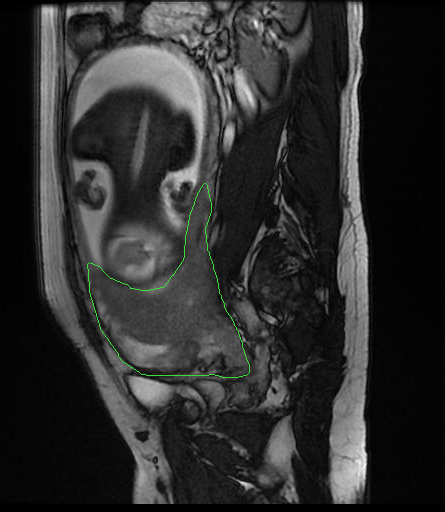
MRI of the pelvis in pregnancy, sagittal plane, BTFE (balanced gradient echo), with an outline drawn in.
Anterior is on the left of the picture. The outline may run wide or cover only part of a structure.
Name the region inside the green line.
The placenta accreta region of interest. At its thickest the region measures about 45% of its long extent. It takes up about 6% of the picture's area.